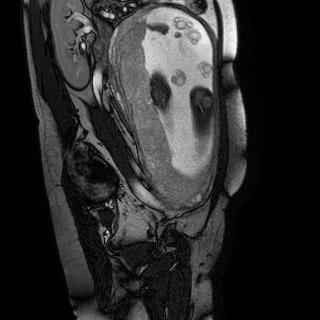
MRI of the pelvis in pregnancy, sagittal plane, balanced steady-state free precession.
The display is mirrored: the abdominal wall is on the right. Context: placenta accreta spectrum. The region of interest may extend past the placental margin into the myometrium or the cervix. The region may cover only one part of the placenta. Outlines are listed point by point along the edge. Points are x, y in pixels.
Region of interest for placenta accreta: outline (135, 12) (117, 25) (111, 43) (110, 81) (120, 117) (137, 144) (152, 194) (176, 212) (192, 210) (203, 204) (213, 171) (210, 162) (207, 173) (197, 178) (185, 178) (171, 169) (139, 47) (143, 21).
- The region is at most about 20% as thick as it is long.
- It fills about 7% of the picture.